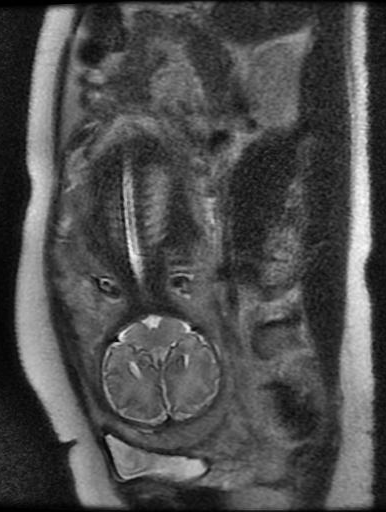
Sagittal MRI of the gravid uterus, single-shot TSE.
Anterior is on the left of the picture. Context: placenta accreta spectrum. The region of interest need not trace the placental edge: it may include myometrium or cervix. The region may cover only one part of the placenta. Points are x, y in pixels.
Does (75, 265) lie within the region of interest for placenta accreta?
Yes, it is inside.
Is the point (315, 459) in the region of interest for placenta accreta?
No, it is outside.
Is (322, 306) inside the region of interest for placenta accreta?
No.